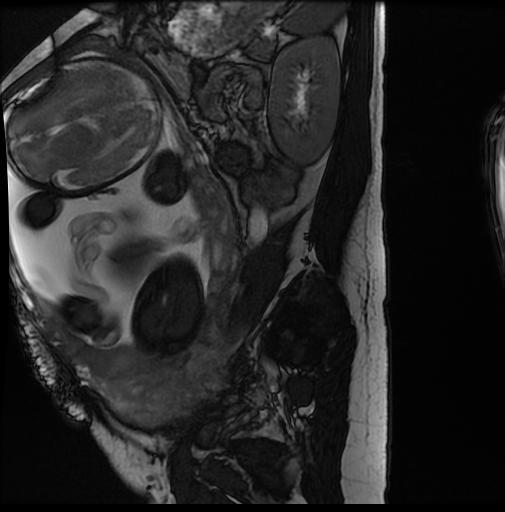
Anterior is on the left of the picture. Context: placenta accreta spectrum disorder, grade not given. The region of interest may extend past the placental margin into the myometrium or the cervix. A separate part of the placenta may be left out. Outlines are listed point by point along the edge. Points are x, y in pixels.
MRI of the pelvis in pregnancy, sagittal plane, balanced steady-state free precession.
Measurements: The region of interest for placenta accreta spans about 55% of the picture's height.
Region of interest for placenta accreta: outline 193,161 211,164 229,199 239,237 223,373 188,418 144,432 116,411 56,351 35,317 102,354 133,351 140,357 170,363 190,354 204,333 216,294 216,257 193,180.